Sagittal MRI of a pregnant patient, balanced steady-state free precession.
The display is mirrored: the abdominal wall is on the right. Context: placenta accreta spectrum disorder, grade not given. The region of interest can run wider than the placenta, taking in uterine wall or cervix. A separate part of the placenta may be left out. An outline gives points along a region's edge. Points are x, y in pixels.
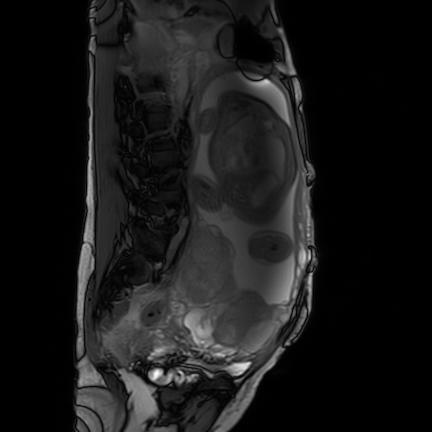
Placenta accreta region of interest: outline 193,207 169,289 167,317 160,327 144,330 133,348 148,355 183,349 210,363 248,359 271,342 289,305 268,306 254,292 237,288 230,245.
- The region fills about 6% of the picture.